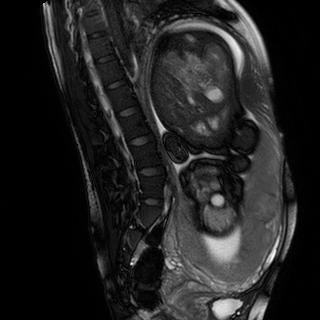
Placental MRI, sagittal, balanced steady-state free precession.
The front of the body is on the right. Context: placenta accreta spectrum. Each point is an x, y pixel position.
Fetal trunk: (192, 72).
Maternal vertebral body: (117, 94) and (148, 156).
Fetal limb: (228, 175).
Placenta: (262, 182).
Fetal face or neck: (218, 218).
Amniotic fluid: (223, 248).
Rectum or sigmoid colon: (153, 253).